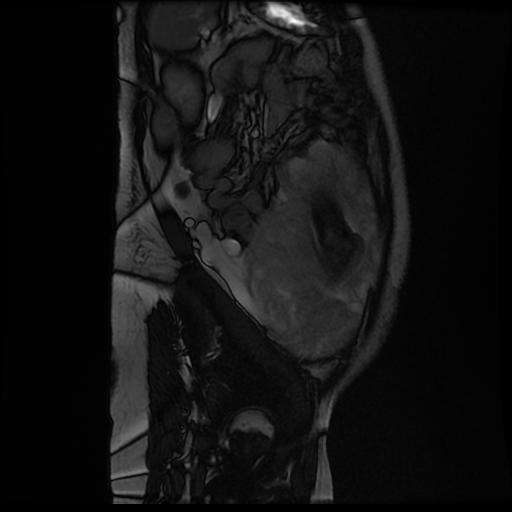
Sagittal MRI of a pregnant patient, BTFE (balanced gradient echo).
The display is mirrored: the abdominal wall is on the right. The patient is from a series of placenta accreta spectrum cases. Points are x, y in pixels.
Position of the maternal bowel: (174, 33), (234, 60) and (164, 118).
Position of the hip bone: (144, 219).
Position of the placenta: (285, 236) and (308, 349).
Position of the gluteal muscle: (164, 331).
Position of the iliopsoas muscle: (251, 383).